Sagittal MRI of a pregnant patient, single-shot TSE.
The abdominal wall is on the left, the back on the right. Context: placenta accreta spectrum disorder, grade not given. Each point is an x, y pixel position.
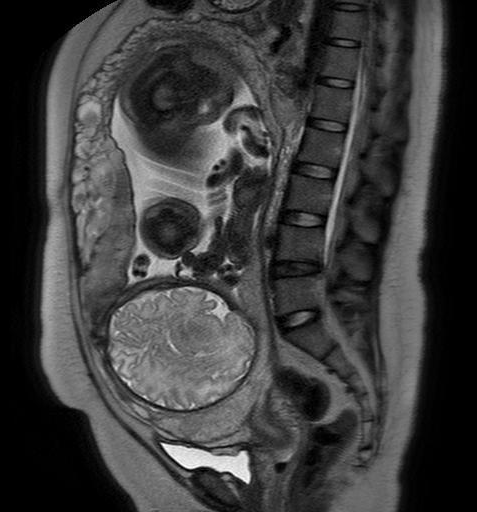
Amniotic fluid: (152, 182).
Placenta: (95, 303).
Subcutaneous fat: (148, 478).
Rectum or sigmoid colon: (307, 479).